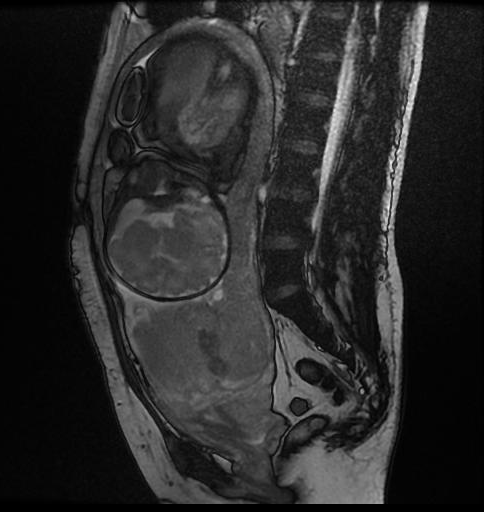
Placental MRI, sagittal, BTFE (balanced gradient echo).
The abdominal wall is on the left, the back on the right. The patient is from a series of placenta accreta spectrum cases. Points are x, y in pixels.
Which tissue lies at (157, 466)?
Subcutaneous fat.
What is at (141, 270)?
Fetal brain.
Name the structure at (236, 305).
Placenta.
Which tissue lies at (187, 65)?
Fetal trunk.